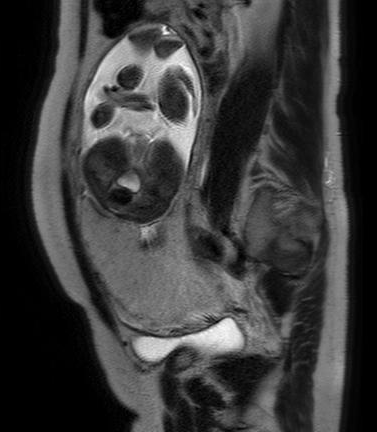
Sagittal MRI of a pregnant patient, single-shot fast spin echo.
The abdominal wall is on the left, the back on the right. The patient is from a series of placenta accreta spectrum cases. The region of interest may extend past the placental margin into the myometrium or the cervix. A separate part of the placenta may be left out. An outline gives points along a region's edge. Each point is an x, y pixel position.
From top to bottom the region of interest for placenta accreta covers roughly 35% of the picture.
{"region of interest for placenta accreta": "outline (187, 193) (193, 252) (229, 293) (228, 311) (197, 330) (156, 335) (129, 325) (106, 299) (81, 248) (78, 211) (84, 197) (100, 215) (133, 224) (144, 246) (159, 248) (178, 201)"}